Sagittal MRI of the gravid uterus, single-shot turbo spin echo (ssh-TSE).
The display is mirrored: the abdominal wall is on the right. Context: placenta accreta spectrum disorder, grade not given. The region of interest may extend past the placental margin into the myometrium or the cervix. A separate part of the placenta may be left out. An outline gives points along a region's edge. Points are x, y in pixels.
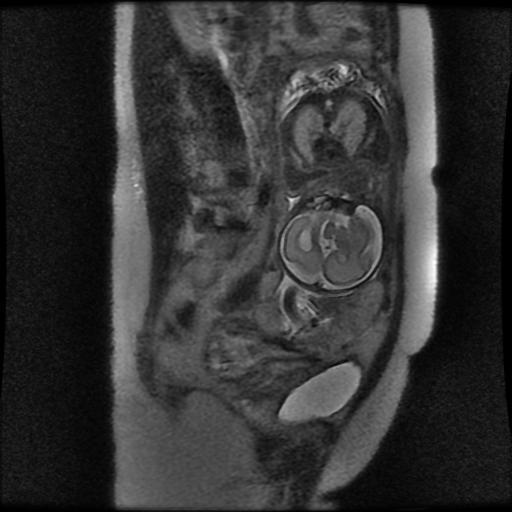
Position of the placental region of interest: outline 282,192 261,268 214,322 205,344 210,373 244,398 274,393 348,349 368,333 385,293 371,283 334,299 313,298 316,319 285,337 285,315 275,299.
- From top to bottom the region covers roughly 40% of the picture.
- It fills about 5% of the picture.